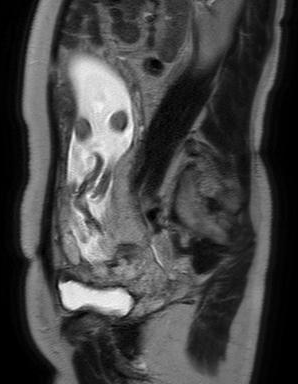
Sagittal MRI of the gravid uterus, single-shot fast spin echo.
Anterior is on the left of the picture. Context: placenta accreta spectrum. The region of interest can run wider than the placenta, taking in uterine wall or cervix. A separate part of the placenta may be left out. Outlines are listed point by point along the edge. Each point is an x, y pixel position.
Placental region of interest: outline (136, 143) (143, 144) (135, 180) (138, 201) (153, 255) (161, 263) (166, 281) (159, 290) (137, 296) (123, 285) (98, 288) (73, 278) (58, 279) (52, 272) (51, 252) (53, 207) (59, 186) (70, 186) (71, 237) (81, 256) (94, 264) (104, 256) (99, 238) (106, 231) (105, 205) (117, 163).
- From top to bottom the region covers roughly 40% of the picture.